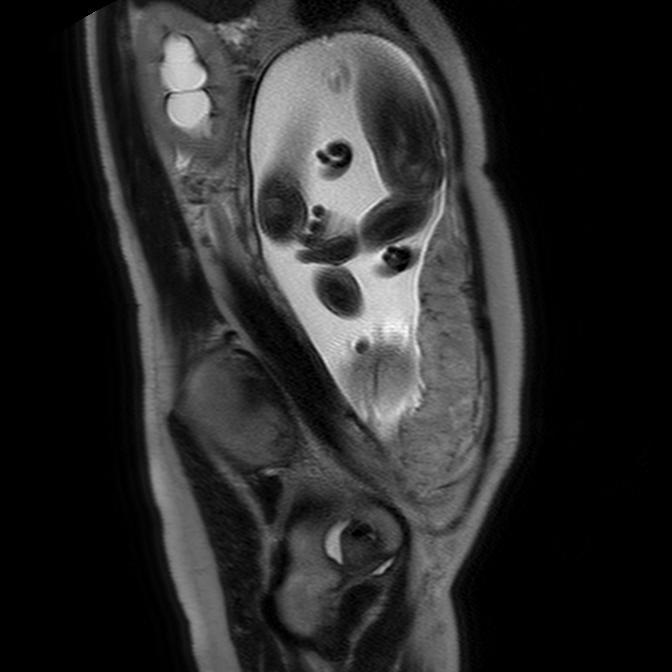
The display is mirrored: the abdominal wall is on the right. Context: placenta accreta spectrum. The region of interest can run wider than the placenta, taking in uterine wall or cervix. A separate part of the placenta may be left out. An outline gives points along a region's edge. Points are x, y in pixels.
Placental MRI, sagittal, single-shot turbo spin echo (ssh-TSE).
Placental region of interest: outline 450,191 422,282 423,401 384,441 399,483 434,498 472,463 486,418 469,251.
Measurements: The region is at most about 25% as thick as it is long. From top to bottom the region covers roughly 45% of the picture.